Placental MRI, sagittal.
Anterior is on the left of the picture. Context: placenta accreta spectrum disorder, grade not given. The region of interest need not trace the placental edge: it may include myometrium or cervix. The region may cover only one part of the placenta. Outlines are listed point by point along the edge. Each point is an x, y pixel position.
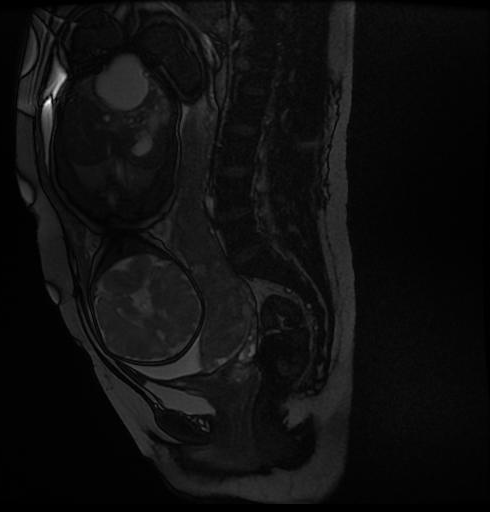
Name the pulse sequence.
Balanced steady-state free precession.
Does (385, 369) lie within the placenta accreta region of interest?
No.
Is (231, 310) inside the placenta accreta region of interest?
Yes, it lies within the region.
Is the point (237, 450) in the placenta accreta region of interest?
No, it lies outside the region.
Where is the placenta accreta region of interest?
Placenta accreta region of interest: outline (206, 95) (217, 128) (203, 200) (221, 250) (255, 303) (253, 357) (261, 371) (255, 394) (196, 395) (167, 384) (203, 372) (201, 340) (207, 300) (196, 276) (172, 248) (170, 227) (178, 206) (184, 122) (188, 111).